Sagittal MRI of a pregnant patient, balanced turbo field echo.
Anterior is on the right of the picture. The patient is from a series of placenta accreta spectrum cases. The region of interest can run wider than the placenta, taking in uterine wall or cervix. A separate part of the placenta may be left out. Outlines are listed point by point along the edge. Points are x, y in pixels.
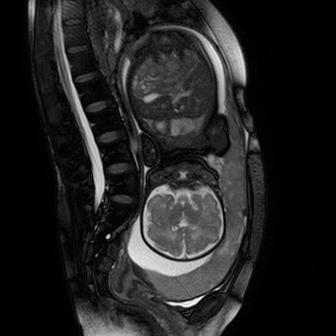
Placental region of interest: outline (228, 106) (233, 146) (226, 159) (223, 175) (229, 212) (222, 245) (209, 263) (180, 277) (146, 275) (133, 268) (124, 254) (113, 276) (113, 284) (119, 293) (136, 298) (147, 292) (166, 301) (185, 301) (215, 289) (229, 272) (238, 255) (245, 229) (247, 175) (240, 121).
Measurements: From top to bottom the region covers roughly 60% of the picture. It is at most about 15% as thick as it is long.